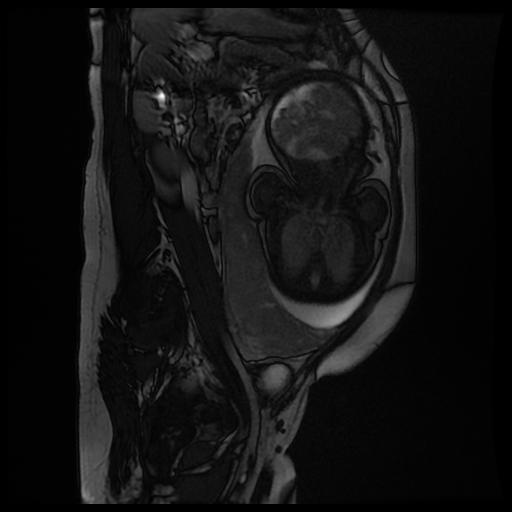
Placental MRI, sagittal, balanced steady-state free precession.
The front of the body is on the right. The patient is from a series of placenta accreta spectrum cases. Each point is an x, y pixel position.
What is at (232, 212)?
Placenta.
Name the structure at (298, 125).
Fetal brain.
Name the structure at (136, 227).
Paraspinal muscle.
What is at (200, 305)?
Iliopsoas muscle.
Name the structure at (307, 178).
Fetal face or neck.